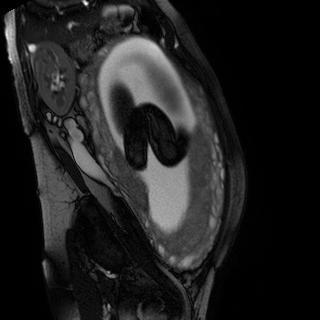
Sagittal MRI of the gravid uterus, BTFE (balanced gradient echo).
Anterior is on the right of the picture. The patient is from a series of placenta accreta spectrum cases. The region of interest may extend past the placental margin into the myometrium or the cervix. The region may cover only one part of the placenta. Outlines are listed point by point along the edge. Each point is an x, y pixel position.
Position of the region of interest for placenta accreta: outline 199,126 192,137 190,201 184,221 175,232 155,228 148,194 115,145 104,158 122,201 132,207 166,266 177,272 195,269 215,245 223,206 221,163 205,129.
From top to bottom the region covers roughly 45% of the picture. It fills about 7% of the picture.